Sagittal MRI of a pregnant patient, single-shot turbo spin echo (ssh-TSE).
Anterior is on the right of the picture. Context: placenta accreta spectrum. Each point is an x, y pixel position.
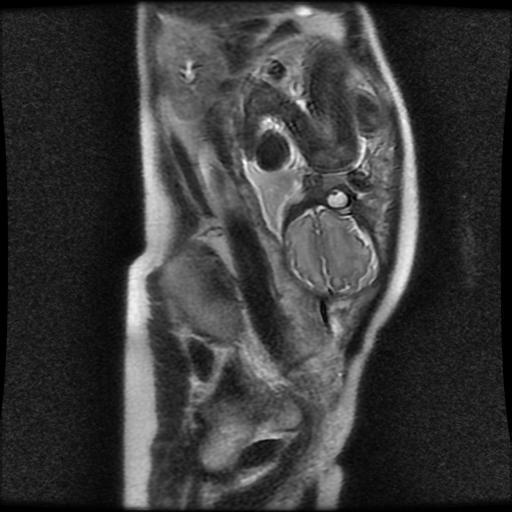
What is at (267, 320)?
Iliopsoas muscle.
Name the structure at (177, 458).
Gluteal muscle.
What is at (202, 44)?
Maternal kidney.
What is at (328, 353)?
Myometrium.
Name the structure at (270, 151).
Fetal trunk.